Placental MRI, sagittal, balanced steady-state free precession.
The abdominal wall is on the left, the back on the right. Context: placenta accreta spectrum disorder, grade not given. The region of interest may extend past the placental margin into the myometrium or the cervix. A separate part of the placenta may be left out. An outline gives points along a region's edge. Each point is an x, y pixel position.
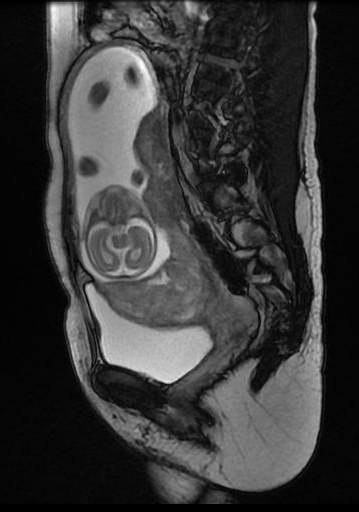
Placental region of interest: outline (176, 223) (220, 286) (250, 298) (256, 319) (241, 336) (215, 340) (200, 325) (165, 330) (136, 324) (90, 282) (131, 283) (151, 275) (168, 258) (165, 231).
The region fills about 5% of the picture. At its thickest the region measures about 40% of its long extent.